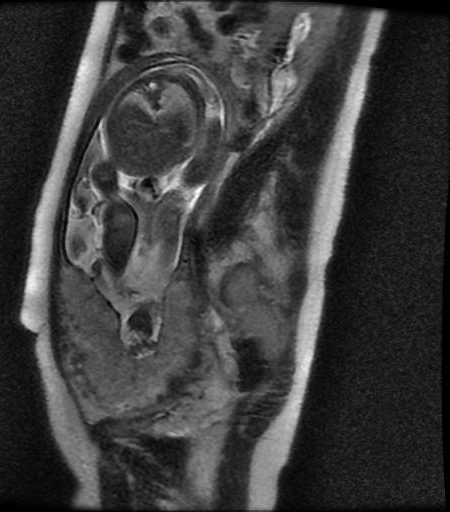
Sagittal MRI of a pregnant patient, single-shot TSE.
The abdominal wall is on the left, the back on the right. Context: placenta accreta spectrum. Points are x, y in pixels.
Fetal brain: (134, 129).
Iliopsoas muscle: (246, 180) and (224, 225).
Paraspinal muscle: (293, 204).
Fetal trunk: (117, 247).
Placenta: (107, 370).